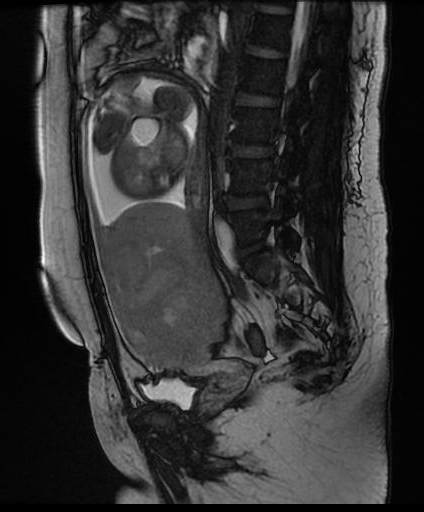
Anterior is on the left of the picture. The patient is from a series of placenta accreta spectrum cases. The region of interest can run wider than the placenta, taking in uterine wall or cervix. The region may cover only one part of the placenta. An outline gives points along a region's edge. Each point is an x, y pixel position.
Placental MRI, sagittal, balanced steady-state free precession.
Position of the region of interest for placenta accreta: outline 148,203 201,210 230,313 223,342 210,357 169,373 147,369 119,334 91,237.
- The region spans about 35% of the picture's height.